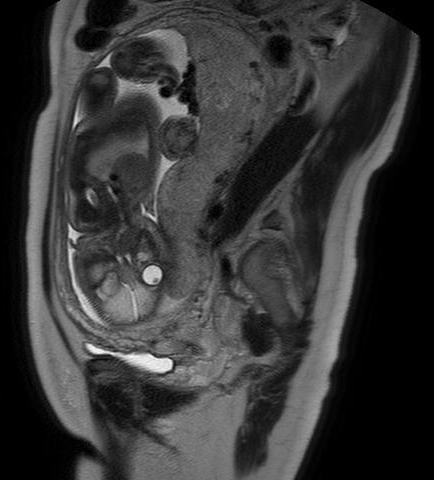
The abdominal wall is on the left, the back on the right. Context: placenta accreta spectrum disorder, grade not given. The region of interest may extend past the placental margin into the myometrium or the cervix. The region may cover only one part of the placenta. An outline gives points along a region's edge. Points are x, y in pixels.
Sagittal MRI of the gravid uterus, single-shot turbo spin echo (ssh-TSE).
Position of the placental region of interest: outline (183, 8) (214, 11) (244, 29) (263, 55) (273, 89) (254, 143) (203, 215) (207, 290) (197, 311) (176, 327) (165, 318) (175, 260) (159, 197) (165, 174) (202, 130) (190, 44) (183, 31) (164, 22) (169, 12).
From top to bottom the region covers roughly 65% of the picture.